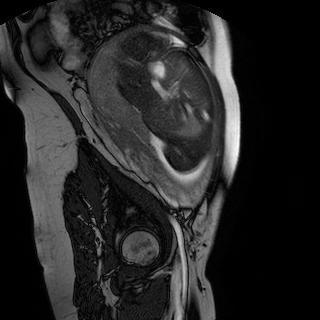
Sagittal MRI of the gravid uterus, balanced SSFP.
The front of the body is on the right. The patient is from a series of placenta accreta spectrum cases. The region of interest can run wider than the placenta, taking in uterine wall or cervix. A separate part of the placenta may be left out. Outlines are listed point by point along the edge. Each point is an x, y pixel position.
The region of interest for placenta accreta is at most about 30% as thick as it is long.
Region of interest for placenta accreta: outline (136, 28) (111, 34) (94, 51) (88, 68) (88, 91) (106, 132) (125, 153) (143, 156) (147, 146) (144, 130) (134, 109) (116, 89) (114, 78) (119, 44).